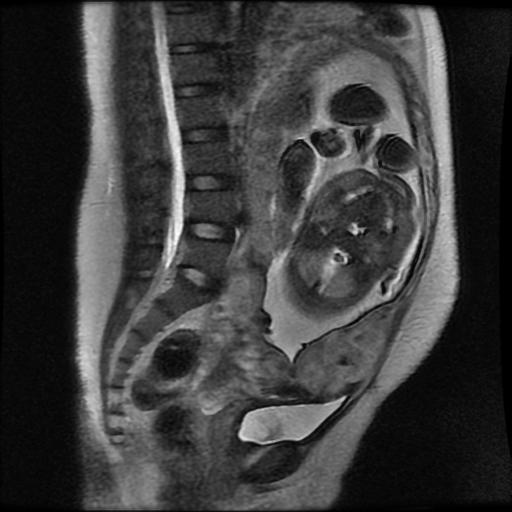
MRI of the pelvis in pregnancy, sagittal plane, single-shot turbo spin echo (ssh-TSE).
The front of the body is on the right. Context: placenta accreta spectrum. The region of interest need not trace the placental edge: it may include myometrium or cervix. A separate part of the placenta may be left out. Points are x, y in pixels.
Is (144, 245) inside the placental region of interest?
No, it lies outside the region.
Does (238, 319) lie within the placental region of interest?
Yes.